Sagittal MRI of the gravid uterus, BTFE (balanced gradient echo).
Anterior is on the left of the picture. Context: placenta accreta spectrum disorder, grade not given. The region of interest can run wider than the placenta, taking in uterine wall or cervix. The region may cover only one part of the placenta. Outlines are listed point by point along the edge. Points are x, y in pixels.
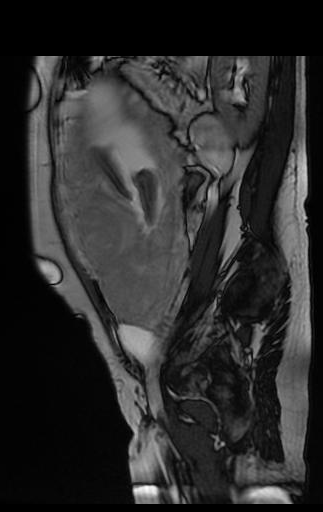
Placental region of interest: outline 125,91 167,119 184,154 182,198 188,257 178,287 165,306 165,326 156,335 138,325 117,322 92,274 66,241 59,219 54,118 70,107 80,112 94,173 127,203 141,226 152,229 166,211 169,191.
Measurements: The region takes up about 11% of the picture's area.